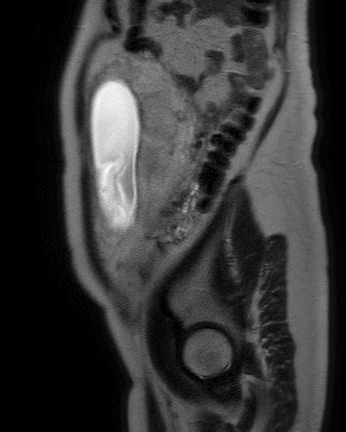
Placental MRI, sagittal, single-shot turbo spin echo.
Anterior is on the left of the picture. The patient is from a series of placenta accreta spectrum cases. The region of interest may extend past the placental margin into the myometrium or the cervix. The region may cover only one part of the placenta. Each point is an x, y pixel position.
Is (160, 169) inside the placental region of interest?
Yes.
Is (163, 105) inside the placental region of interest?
Yes.